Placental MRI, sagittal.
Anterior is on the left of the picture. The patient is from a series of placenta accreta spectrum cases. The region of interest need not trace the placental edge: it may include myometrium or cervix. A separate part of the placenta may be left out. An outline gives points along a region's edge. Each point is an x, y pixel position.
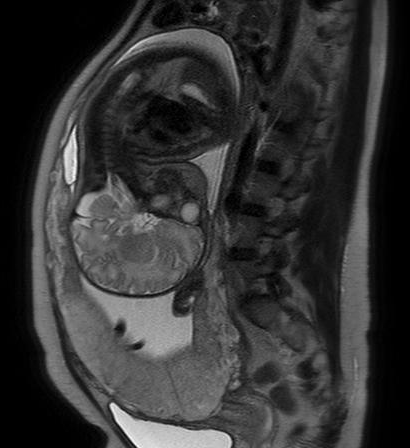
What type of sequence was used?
Single-shot turbo spin echo (ssh-TSE).
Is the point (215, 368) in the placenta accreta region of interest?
Yes, it lies within the region.
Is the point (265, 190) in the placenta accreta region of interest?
No, it lies outside the region.
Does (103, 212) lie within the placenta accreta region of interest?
No, it lies outside the region.
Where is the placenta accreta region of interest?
Placenta accreta region of interest: outline 60,181 69,197 63,223 78,287 108,320 108,332 145,362 170,361 195,346 195,301 208,282 210,255 218,247 227,308 243,331 245,385 267,400 275,414 272,436 254,442 214,426 147,417 120,404 82,369 63,333 46,267 45,208.